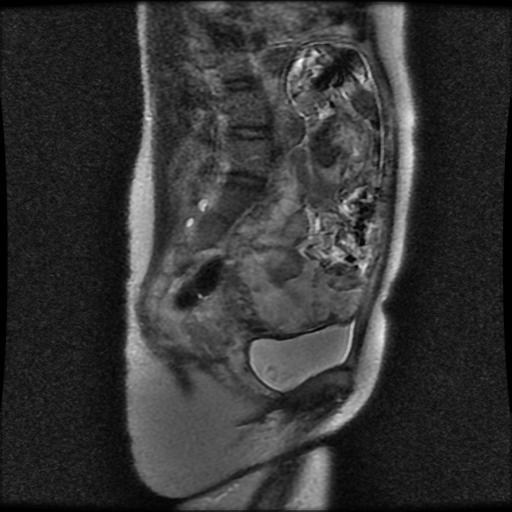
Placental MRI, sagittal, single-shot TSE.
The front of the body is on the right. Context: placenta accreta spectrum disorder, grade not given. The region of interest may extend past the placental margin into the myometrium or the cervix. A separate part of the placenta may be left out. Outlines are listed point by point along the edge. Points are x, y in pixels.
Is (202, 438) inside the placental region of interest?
No, it is outside.
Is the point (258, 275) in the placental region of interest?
Yes.
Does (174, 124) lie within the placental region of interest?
No, it lies outside the region.
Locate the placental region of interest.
Placental region of interest: outline 283,160 258,204 233,230 224,289 193,312 190,332 203,353 219,357 250,336 289,337 346,323 364,294 369,265 332,263 300,249 312,229 310,212.